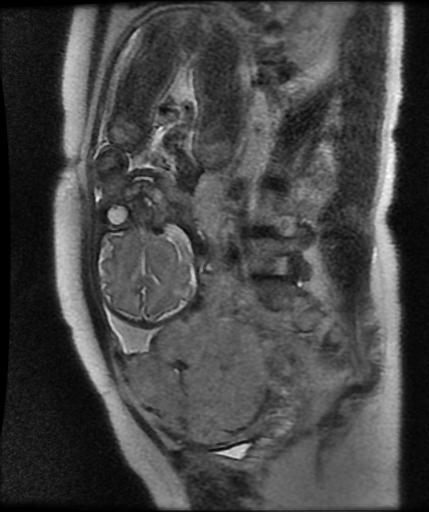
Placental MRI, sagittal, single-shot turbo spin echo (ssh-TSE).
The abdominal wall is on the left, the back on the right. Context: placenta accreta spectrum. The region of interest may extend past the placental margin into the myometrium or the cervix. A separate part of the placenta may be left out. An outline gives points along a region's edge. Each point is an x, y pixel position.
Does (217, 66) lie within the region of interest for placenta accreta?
No, it lies outside the region.
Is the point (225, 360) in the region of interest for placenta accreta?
Yes, it is inside.
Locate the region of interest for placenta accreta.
Region of interest for placenta accreta: outline 212,171 221,187 222,239 236,276 269,322 283,330 297,376 260,434 200,448 154,421 119,356 152,351 154,338 192,314 202,297 212,276 211,256 193,197.